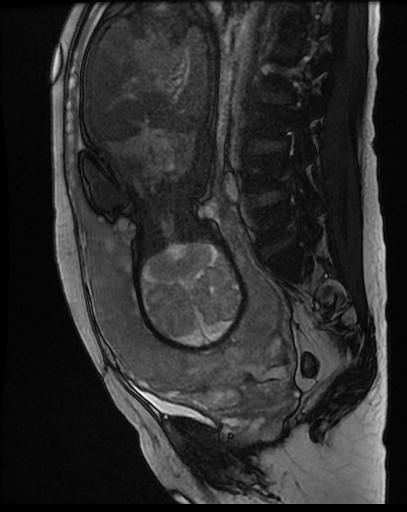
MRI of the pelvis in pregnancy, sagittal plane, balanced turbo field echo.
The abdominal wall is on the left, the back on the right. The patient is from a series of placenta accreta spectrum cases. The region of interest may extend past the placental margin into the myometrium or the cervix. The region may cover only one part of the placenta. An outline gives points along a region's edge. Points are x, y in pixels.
The placenta accreta region of interest takes up about 10% of the picture's area.
Placenta accreta region of interest: outline 71,163 93,215 122,228 134,300 148,330 164,347 194,359 218,355 246,315 247,280 220,217 234,208 256,262 286,303 292,402 271,418 218,421 162,400 129,377 93,318 69,195.